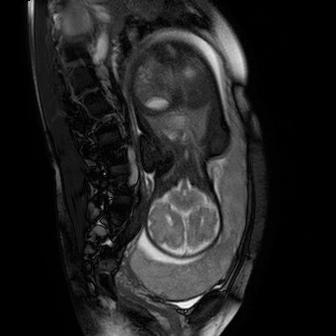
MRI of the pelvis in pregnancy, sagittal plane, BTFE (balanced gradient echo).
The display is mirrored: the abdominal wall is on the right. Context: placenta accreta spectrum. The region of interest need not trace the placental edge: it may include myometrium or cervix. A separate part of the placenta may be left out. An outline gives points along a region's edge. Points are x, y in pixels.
Region of interest for placenta accreta: outline 228,81 233,119 233,152 222,177 220,198 223,229 219,240 206,256 195,263 166,267 142,255 136,246 135,235 117,278 121,291 125,293 146,293 169,302 182,301 205,292 216,282 223,282 230,273 245,226 246,146 244,129.
The region takes up about 6% of the picture's area. From top to bottom the region covers roughly 65% of the picture.